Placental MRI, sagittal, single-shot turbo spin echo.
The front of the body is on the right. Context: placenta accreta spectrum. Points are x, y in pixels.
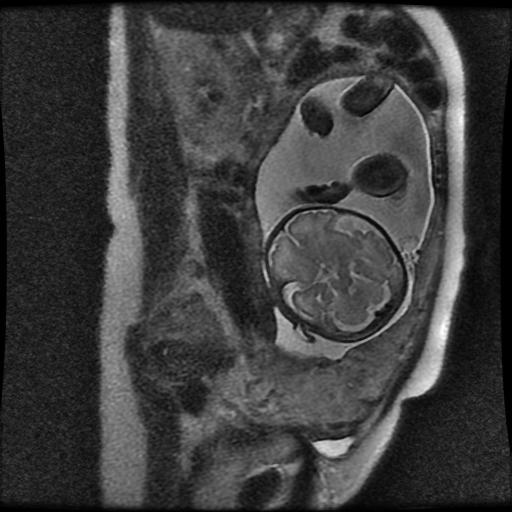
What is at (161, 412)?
Gluteal muscle.
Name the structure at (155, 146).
Paraspinal muscle.
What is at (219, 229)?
Iliopsoas muscle.
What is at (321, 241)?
Fetal brain.
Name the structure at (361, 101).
Fetal limb.